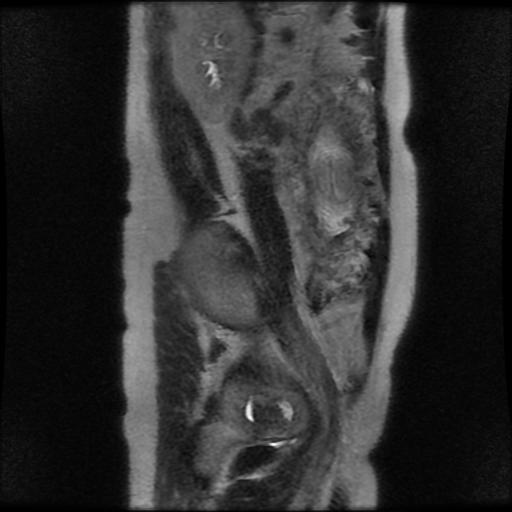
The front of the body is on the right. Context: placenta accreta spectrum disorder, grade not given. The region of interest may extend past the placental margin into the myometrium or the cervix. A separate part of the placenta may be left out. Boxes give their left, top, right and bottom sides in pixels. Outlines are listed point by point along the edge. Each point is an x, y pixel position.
Placental MRI, sagittal, single-shot turbo spin echo, slices from one side toward the other.
Image 1: region of interest for placenta accreta, outline (350, 96) (336, 114) (356, 176) (356, 200) (350, 227) (328, 241) (314, 219) (306, 178) (316, 103) (290, 137) (288, 212) (306, 265) (307, 291) (315, 306) (350, 295) (366, 280) (367, 259) (379, 223) (376, 135) (363, 98).
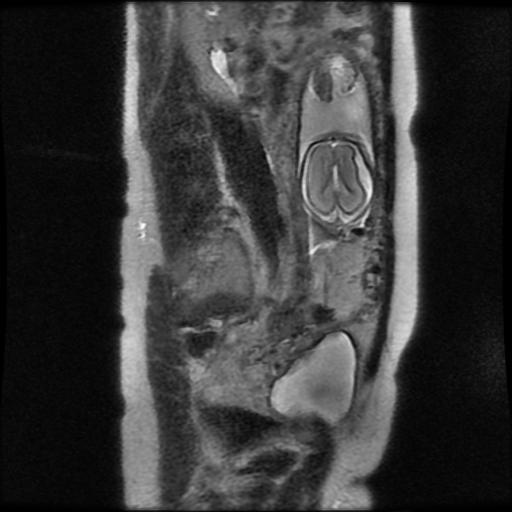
Image 2: region of interest, outline (282, 98) (264, 133) (286, 218) (286, 266) (270, 305) (246, 321) (235, 343) (247, 368) (274, 375) (336, 324) (377, 303) (383, 241) (380, 229) (367, 228) (318, 256) (307, 249) (297, 103).
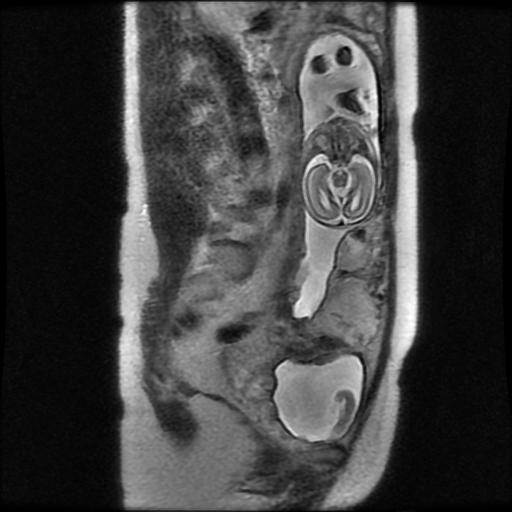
Image 3: region of interest, outline (297, 200) (268, 304) (223, 357) (239, 387) (258, 385) (276, 361) (318, 364) (355, 352) (374, 337) (389, 310) (384, 219) (345, 235) (324, 303) (306, 319) (290, 317) (303, 258).
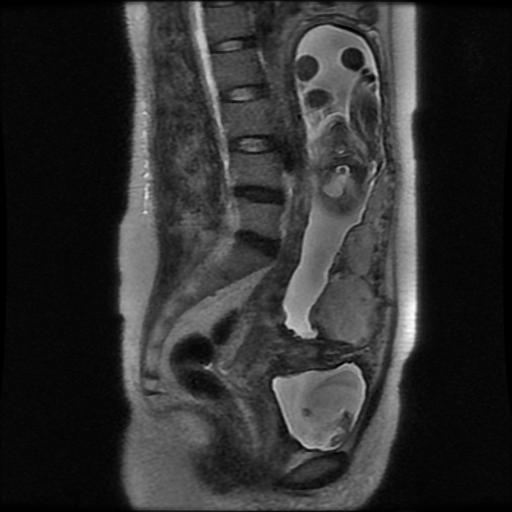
Image 4: region of interest, outline (387, 159) (375, 178) (361, 221) (346, 236) (316, 298) (309, 319) (319, 331) (309, 338) (293, 335) (283, 316) (310, 217) (311, 195) (303, 178) (297, 184) (290, 226) (276, 258) (220, 342) (219, 365) (241, 382) (301, 367) (341, 364) (359, 355) (377, 333) (385, 308) (383, 282) (394, 188).
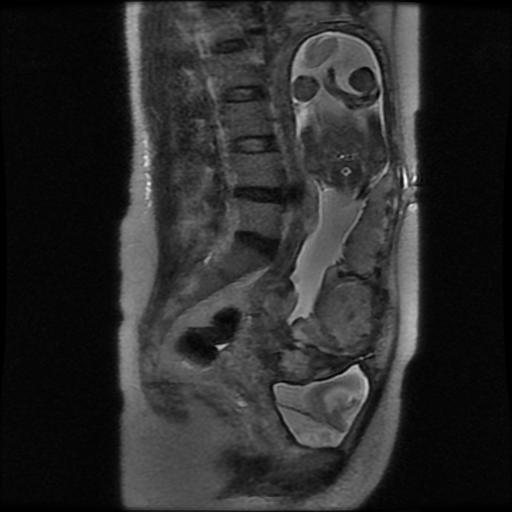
Image 5: region of interest, outline (297, 156) (293, 171) (305, 188) (287, 237) (252, 296) (244, 327) (243, 364) (272, 384) (343, 372) (373, 347) (383, 318) (378, 288) (398, 191) (393, 171) (376, 186) (313, 311) (285, 327) (297, 305) (297, 289) (288, 279) (295, 248) (317, 224) (320, 207).
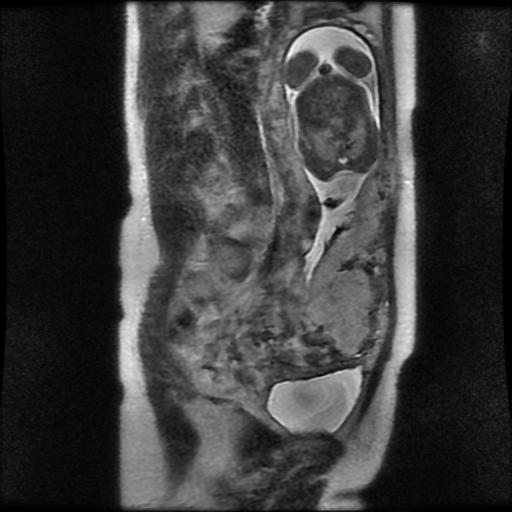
Image 6: region of interest, outline (281, 51) (265, 60) (263, 93) (277, 197) (273, 230) (257, 263) (196, 325) (183, 348) (199, 387) (257, 399) (289, 377) (353, 366) (381, 336) (389, 311) (385, 167) (355, 196) (355, 220) (337, 230) (311, 276) (302, 276) (300, 258) (322, 213) (294, 156) (282, 103).
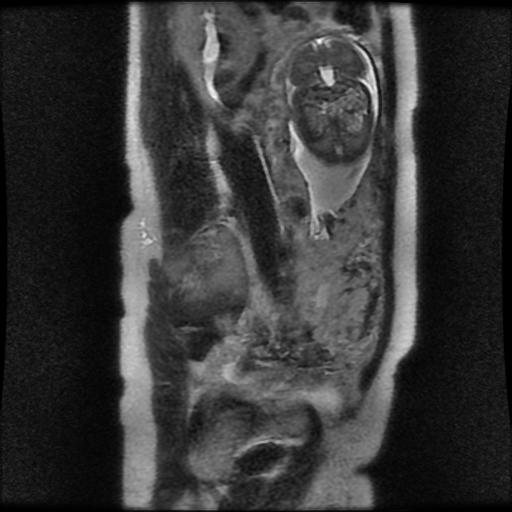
Image 7: region of interest, outline (278, 75) (268, 85) (262, 139) (284, 231) (291, 306) (330, 361) (347, 369) (372, 347) (386, 299) (372, 163) (329, 221) (329, 236) (313, 235) (308, 188) (289, 145).
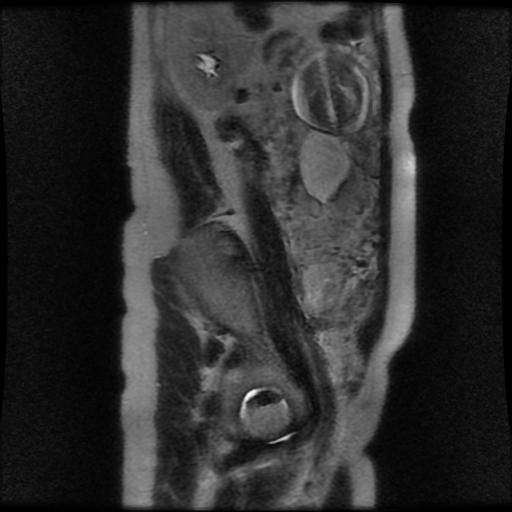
Image 8: region of interest, box left=260, top=115, right=379, bottom=330.
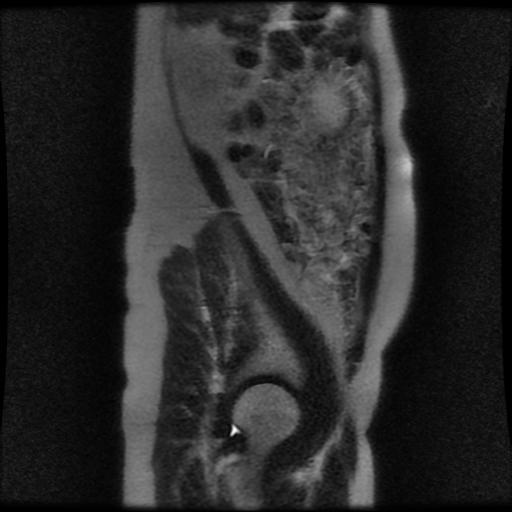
Image 9: region of interest, box left=281, top=115, right=368, bottom=271.
The region is largest on image 6.